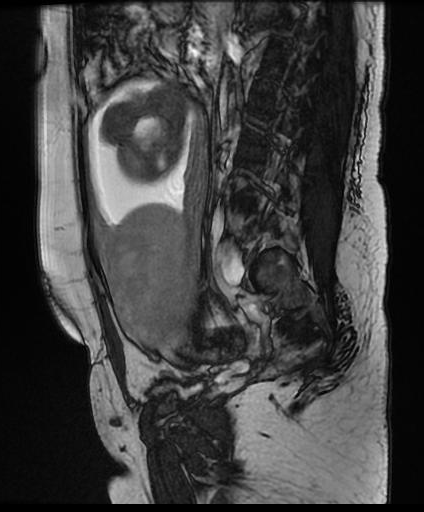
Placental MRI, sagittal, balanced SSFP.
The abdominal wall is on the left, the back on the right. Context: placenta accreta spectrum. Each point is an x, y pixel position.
Maternal bowel: (86, 30).
Maternal vertebral body: (263, 104).
Paraspinal muscle: (323, 118) and (321, 205).
Subcutaneous fat: (356, 256).
Placenta: (169, 296).
Gluteal muscle: (325, 361).